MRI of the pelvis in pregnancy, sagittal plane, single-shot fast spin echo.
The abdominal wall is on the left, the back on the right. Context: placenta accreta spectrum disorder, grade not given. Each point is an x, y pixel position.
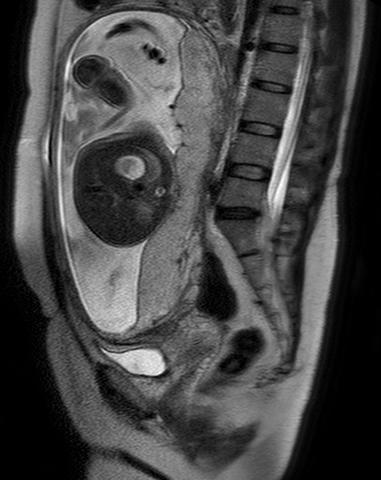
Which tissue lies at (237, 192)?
Maternal vertebral body.
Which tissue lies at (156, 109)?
Amniotic fluid.
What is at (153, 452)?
Subcutaneous fat.